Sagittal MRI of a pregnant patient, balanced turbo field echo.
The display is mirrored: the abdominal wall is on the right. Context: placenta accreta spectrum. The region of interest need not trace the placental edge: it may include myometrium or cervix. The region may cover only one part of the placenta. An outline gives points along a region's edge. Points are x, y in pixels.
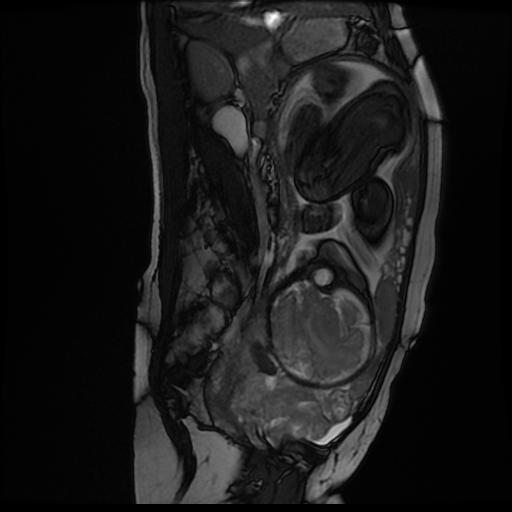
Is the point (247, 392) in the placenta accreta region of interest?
Yes.
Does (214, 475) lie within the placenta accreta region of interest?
No.
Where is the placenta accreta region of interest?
Placenta accreta region of interest: outline 388,274 376,292 383,348 352,386 327,394 296,385 283,371 278,377 262,342 256,286 233,319 202,390 213,425 245,444 267,447 283,437 320,440 349,418 363,402 391,335 395,282.